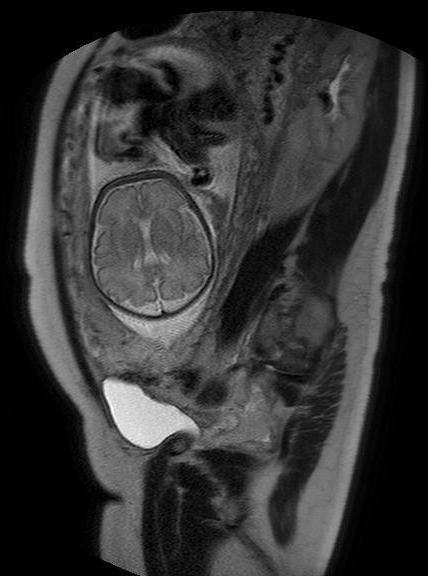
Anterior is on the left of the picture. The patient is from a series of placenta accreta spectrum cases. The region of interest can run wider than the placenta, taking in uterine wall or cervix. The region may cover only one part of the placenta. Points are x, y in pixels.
Sagittal MRI of the gravid uterus.
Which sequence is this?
Single-shot TSE.
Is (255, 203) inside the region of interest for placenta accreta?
No, it is outside.
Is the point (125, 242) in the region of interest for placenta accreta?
No, it lies outside the region.
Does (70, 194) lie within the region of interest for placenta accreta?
Yes, it lies within the region.